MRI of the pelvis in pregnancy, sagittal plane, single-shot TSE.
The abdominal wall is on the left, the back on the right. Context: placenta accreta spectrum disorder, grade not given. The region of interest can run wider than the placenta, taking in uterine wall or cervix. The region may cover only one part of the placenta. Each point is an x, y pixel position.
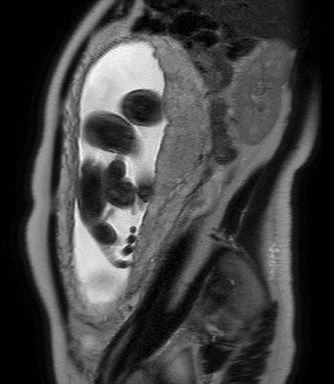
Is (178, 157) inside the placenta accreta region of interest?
Yes.
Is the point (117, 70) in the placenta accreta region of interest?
No, it is outside.
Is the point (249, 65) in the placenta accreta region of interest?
No, it lies outside the region.